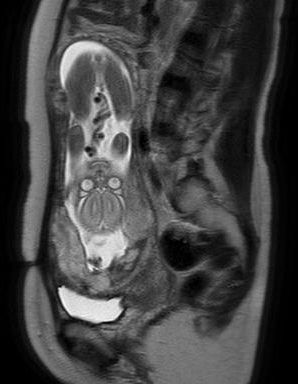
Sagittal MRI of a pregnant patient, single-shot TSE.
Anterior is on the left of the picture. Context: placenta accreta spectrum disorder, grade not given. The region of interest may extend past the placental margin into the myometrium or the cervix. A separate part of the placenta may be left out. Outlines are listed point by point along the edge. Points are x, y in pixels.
- The region of interest for placenta accreta takes up about 7% of the picture's area.
Position of the region of interest for placenta accreta: outline (135, 154) (155, 217) (159, 254) (173, 278) (161, 303) (146, 307) (124, 306) (122, 294) (108, 299) (89, 297) (62, 282) (52, 268) (48, 241) (57, 195) (65, 216) (78, 235) (84, 268) (90, 273) (111, 268) (129, 246) (124, 227) (127, 214) (125, 181).